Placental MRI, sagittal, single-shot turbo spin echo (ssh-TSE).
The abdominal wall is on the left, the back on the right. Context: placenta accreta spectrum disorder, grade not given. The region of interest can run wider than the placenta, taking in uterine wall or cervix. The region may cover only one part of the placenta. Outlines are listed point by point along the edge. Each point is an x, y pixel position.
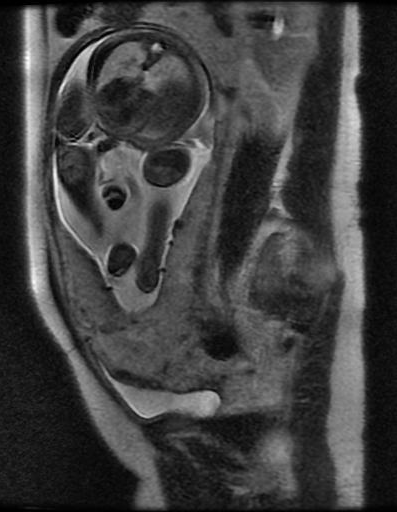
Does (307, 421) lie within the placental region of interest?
No.
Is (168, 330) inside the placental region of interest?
Yes, it lies within the region.
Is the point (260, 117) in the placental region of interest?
No, it is outside.
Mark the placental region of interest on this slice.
Placental region of interest: outline 220,164 201,268 196,337 205,356 228,364 228,380 218,392 178,394 142,388 112,376 78,323 65,288 54,216 95,263 108,295 120,309 142,313 156,303 163,289 170,242 194,189 209,167.